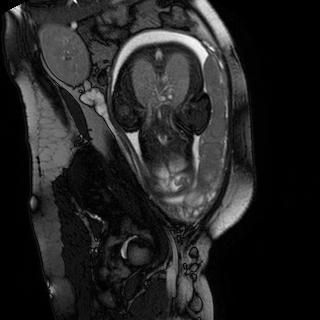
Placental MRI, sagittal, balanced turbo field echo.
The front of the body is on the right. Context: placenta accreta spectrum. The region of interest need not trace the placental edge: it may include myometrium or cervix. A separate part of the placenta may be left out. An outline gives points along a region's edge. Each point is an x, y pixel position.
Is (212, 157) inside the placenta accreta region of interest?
Yes.
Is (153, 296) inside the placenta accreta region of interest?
No.
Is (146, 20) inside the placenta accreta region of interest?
No, it lies outside the region.
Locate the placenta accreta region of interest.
Placenta accreta region of interest: outline (214, 52) (206, 61) (208, 89) (215, 99) (214, 116) (201, 140) (199, 182) (183, 203) (161, 202) (180, 221) (199, 220) (204, 215) (215, 200) (224, 174) (228, 90) (222, 59).